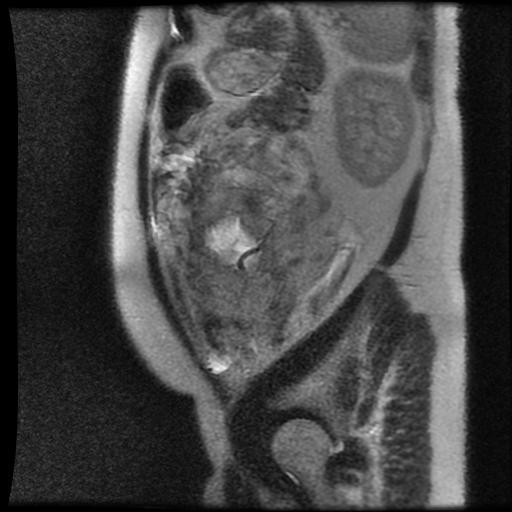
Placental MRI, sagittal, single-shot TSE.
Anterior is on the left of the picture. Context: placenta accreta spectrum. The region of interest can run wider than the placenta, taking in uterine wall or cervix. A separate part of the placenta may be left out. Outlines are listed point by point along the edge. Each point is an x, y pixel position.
Region of interest for placenta accreta: outline (232, 182) (321, 205) (335, 247) (312, 284) (293, 295) (273, 335) (236, 356) (207, 331) (197, 293) (200, 260) (211, 249) (235, 269) (260, 272) (261, 242) (237, 210) (206, 227) (197, 223) (202, 196).
- The region fills about 5% of the picture.